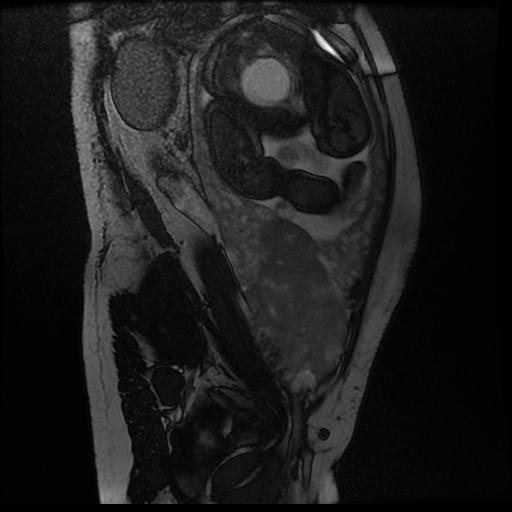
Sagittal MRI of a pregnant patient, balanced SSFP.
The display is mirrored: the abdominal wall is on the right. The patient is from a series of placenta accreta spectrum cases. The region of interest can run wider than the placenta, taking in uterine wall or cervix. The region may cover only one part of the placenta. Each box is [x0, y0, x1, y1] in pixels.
Placental region of interest: box [219, 216, 353, 392].
The region is at most about 50% as thick as it is long.